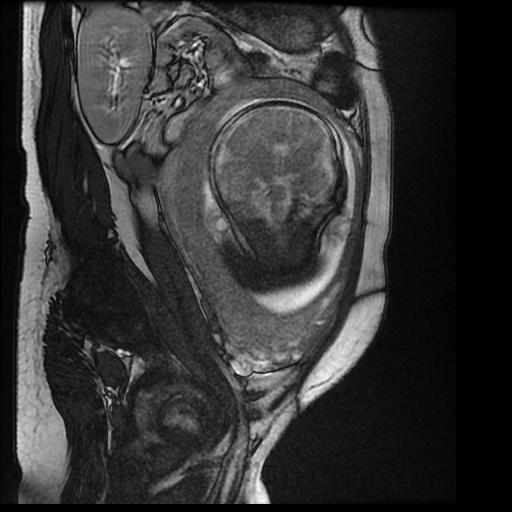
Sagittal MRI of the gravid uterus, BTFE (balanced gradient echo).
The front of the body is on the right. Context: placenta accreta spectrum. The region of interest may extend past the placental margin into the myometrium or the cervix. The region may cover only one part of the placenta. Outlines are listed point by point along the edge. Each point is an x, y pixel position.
From top to bottom the placental region of interest covers roughly 60% of the picture.
{"placental region of interest": "outline 246,77 220,87 199,110 165,162 159,193 170,230 220,324 233,368 245,376 253,370 291,365 318,341 343,297 350,256 350,251 337,280 324,295 294,313 262,309 220,260 202,227 200,205 205,160 218,120 235,101 253,93 331,105 307,85 283,78"}